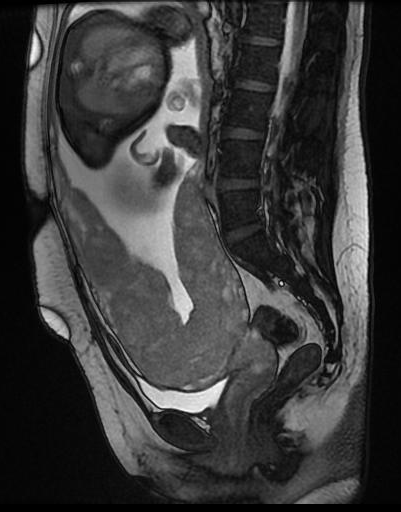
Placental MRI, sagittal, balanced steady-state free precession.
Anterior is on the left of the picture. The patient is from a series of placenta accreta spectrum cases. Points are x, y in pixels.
{"amniotic fluid": "(185, 70)", "subcutaneous fat": "(348, 235) and (61, 295)", "placenta": "(104, 261)"}